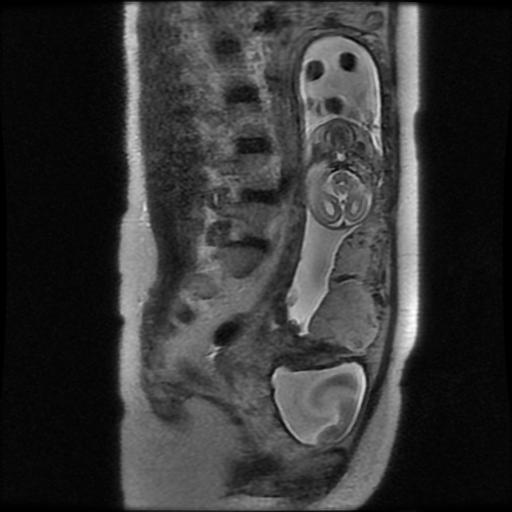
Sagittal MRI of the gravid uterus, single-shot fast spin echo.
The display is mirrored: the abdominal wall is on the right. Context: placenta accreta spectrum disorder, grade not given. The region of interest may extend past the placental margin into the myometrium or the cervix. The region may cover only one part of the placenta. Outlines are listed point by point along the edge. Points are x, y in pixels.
The placenta accreta region of interest takes up about 5% of the picture's area.
Placenta accreta region of interest: outline 391,182 337,256 330,273 333,289 319,306 306,335 291,330 286,315 305,212 295,201 267,289 241,320 225,358 263,373 276,364 309,366 361,358 378,324 384,297 385,238 393,210.